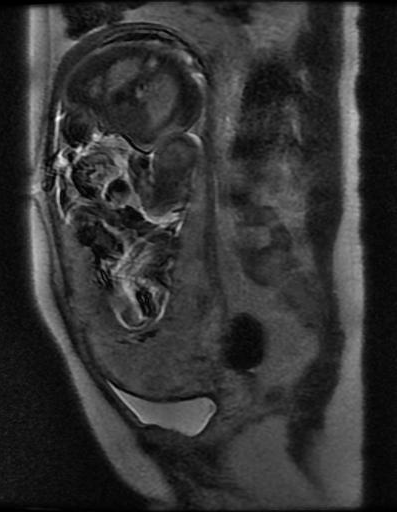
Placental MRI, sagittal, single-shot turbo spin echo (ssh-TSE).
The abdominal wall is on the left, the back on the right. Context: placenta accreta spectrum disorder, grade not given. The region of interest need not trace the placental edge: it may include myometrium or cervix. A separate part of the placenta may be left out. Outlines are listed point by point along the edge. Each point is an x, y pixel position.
The placenta accreta region of interest fills about 9% of the picture. It spans about 50% of the picture's height.
Position of the placenta accreta region of interest: outline 207,153 226,307 220,360 254,378 251,405 218,407 209,394 151,400 113,384 92,357 55,245 55,214 77,245 92,253 97,283 118,325 154,327 168,315 171,273.